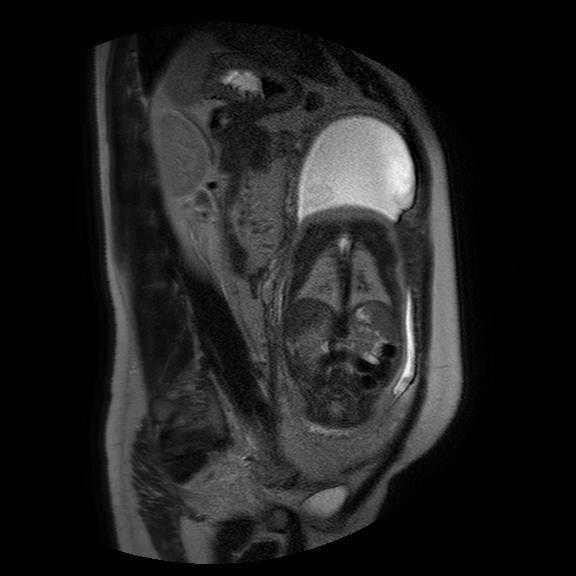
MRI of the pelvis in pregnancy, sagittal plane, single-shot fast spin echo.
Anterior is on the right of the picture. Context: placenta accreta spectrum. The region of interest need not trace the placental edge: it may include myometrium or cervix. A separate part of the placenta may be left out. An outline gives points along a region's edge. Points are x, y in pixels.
Placenta accreta region of interest: outline (274, 368) (281, 446) (296, 470) (315, 482) (348, 473) (374, 456) (412, 407) (414, 380) (371, 428) (343, 438) (324, 435) (304, 427).
The region spans about 20% of the picture's height.